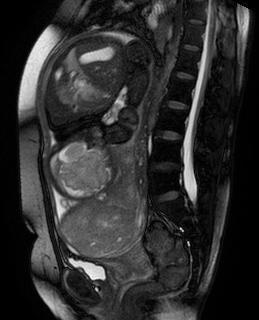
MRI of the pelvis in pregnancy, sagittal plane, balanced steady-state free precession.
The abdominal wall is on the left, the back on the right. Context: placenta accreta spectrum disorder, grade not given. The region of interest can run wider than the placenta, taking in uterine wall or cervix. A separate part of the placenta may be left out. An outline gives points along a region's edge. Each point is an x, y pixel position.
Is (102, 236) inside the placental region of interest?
Yes.
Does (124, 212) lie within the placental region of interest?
Yes, it lies within the region.
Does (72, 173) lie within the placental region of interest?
No.
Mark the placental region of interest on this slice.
Placental region of interest: outline (146, 132) (149, 187) (143, 240) (154, 272) (146, 280) (120, 283) (107, 265) (69, 251) (56, 228) (74, 205) (103, 199) (119, 178) (114, 148) (128, 146).